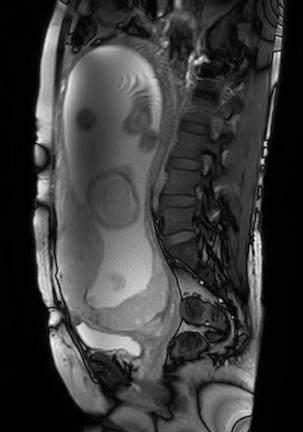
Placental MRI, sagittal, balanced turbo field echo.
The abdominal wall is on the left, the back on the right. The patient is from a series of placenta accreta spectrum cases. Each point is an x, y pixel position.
Position of the amniotic fluid: (98, 93), (93, 140) and (130, 264).
Position of the maternal vertebral body: (176, 212).
Position of the placenta: (84, 241) and (113, 319).
Position of the pubic bone: (112, 377).